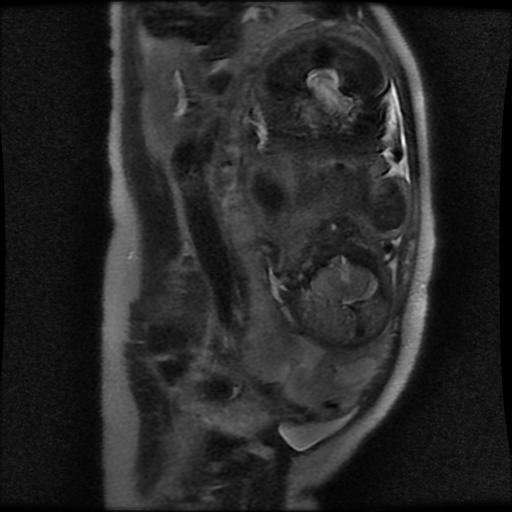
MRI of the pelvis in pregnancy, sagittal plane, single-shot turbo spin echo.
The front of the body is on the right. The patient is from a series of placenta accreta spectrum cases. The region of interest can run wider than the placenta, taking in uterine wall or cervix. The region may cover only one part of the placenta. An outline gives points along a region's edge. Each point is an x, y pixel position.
The placental region of interest is at most about 30% as thick as it is long. It takes up about 5% of the picture's area.
Placental region of interest: outline 223,181 220,211 237,248 239,285 247,312 247,387 257,403 300,421 333,418 352,409 387,365 397,315 388,341 339,351 306,341 292,331 271,294 268,269 249,211 234,183.